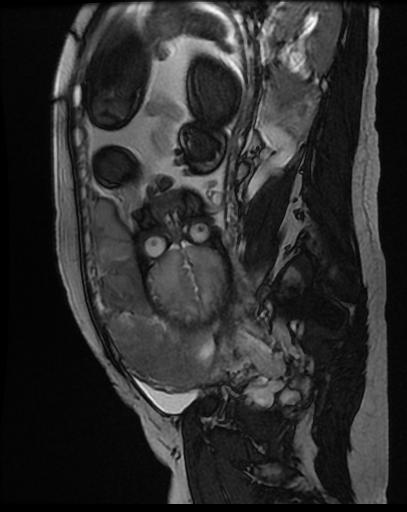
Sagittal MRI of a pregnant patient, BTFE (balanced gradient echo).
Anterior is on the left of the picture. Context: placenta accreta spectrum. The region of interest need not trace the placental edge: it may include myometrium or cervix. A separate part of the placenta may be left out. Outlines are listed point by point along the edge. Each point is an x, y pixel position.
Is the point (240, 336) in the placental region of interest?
Yes, it lies within the region.
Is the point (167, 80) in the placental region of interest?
No, it lies outside the region.
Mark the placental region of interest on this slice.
Placental region of interest: outline 85,192 104,199 123,223 142,288 164,328 205,331 228,312 236,294 237,253 254,292 253,311 274,341 278,373 238,387 228,379 180,392 164,391 137,379 101,321 93,296 84,245.